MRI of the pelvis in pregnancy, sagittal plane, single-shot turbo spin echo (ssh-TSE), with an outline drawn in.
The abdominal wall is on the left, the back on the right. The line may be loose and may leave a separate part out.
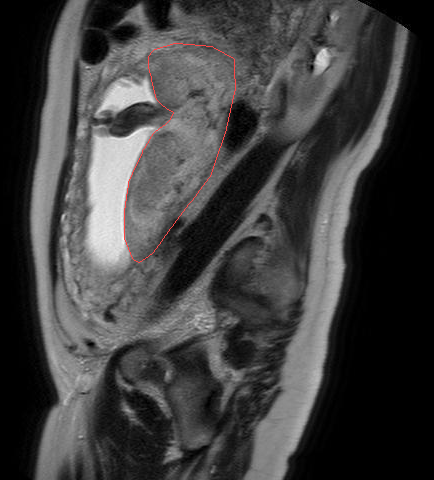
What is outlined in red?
The region of interest for placenta accreta. It fills about 6% of the picture.